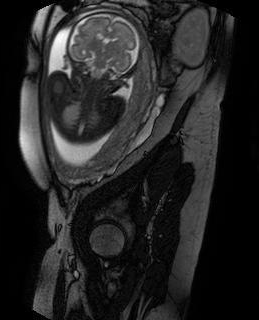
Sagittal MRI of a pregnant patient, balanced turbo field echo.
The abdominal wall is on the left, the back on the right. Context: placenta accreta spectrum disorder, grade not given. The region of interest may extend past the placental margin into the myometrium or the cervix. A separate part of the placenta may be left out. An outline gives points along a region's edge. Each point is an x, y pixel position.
Position of the placenta accreta region of interest: outline (146, 33) (157, 75) (153, 101) (142, 125) (110, 174) (96, 183) (82, 183) (73, 188) (64, 185) (55, 170) (51, 148) (63, 164) (71, 168) (84, 168) (98, 154) (126, 111).
The region fills about 5% of the picture.